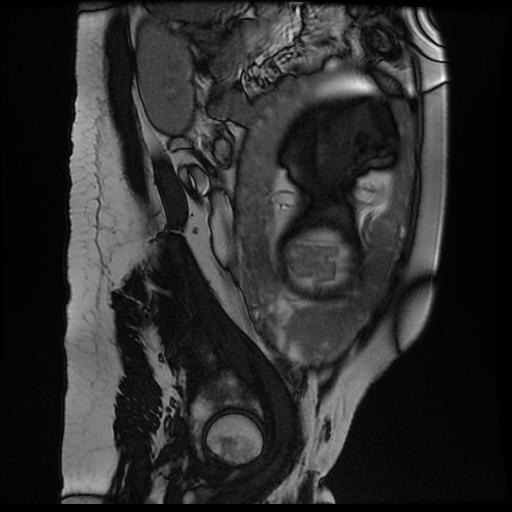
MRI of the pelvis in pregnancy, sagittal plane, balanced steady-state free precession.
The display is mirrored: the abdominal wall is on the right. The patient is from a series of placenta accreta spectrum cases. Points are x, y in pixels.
Position of the paraspinal muscle: (122, 62).
Position of the maternal kidney: (165, 94).
Position of the placenta: (256, 187) and (380, 265).
Position of the subcutaneous fat: (89, 277).
Position of the iliopsoas muscle: (188, 317).
Position of the gluteal muscle: (137, 405) and (137, 478).